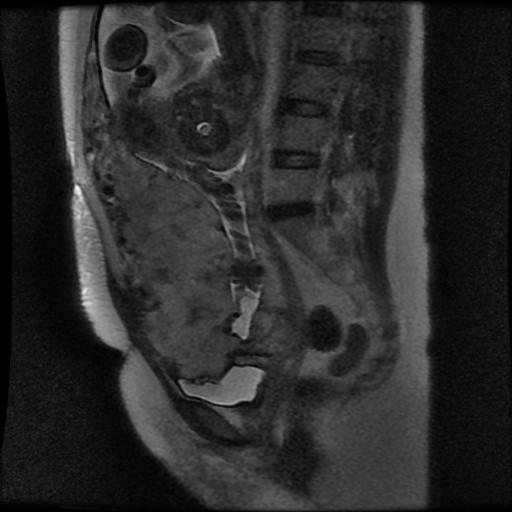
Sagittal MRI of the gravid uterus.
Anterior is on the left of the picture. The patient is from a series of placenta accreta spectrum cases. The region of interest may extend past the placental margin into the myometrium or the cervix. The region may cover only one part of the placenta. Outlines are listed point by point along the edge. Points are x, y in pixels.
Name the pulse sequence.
Single-shot TSE.
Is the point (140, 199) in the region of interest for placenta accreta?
Yes, it lies within the region.
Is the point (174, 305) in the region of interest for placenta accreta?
Yes, it is inside.
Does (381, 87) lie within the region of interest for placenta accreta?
No.
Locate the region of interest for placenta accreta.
Region of interest for placenta accreta: outline (97, 141) (117, 141) (136, 160) (197, 189) (224, 227) (230, 251) (228, 329) (247, 340) (263, 295) (262, 263) (247, 221) (257, 148) (262, 220) (294, 287) (302, 323) (292, 361) (233, 364) (219, 380) (200, 381) (160, 359) (98, 193).